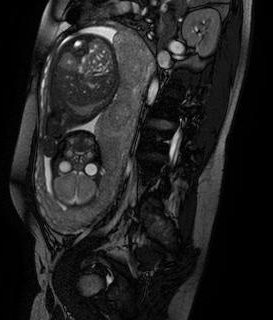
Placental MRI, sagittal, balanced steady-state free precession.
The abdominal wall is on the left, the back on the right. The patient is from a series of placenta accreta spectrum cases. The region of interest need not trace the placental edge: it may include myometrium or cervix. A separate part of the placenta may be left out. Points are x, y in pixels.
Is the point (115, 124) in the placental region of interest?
Yes, it is inside.
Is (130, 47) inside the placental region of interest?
Yes, it lies within the region.
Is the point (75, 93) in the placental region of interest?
No.